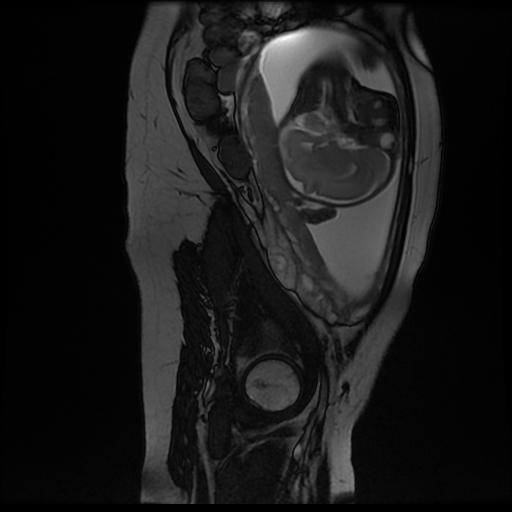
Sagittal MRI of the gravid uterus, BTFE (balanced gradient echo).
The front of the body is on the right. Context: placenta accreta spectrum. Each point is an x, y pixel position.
Position of the maternal bowel: (215, 29).
Position of the subcutaneous fat: (161, 149).
Position of the fetal brain: (334, 172).
Position of the placenta: (267, 177).
Position of the amniotic fluid: (352, 244).
Position of the hip bone: (247, 332).
Position of the iliopsoas muscle: (298, 338).
Position of the gluteal muscle: (196, 366).